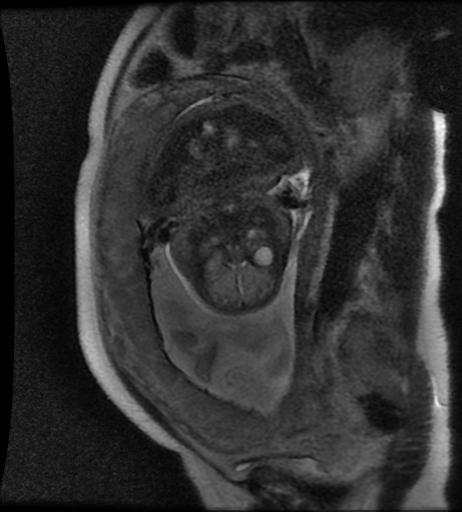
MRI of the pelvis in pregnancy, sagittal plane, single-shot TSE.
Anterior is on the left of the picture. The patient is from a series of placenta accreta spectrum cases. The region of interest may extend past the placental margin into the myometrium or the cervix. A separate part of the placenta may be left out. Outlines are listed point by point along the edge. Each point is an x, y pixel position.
- From top to bottom the placenta accreta region of interest covers roughly 50% of the picture.
- At its thickest the region measures about 15% of its long extent.
Placenta accreta region of interest: outline (108, 188) (136, 222) (144, 243) (152, 319) (165, 355) (183, 383) (244, 416) (264, 413) (302, 426) (282, 438) (237, 450) (207, 443) (168, 411) (132, 371) (107, 327) (100, 208).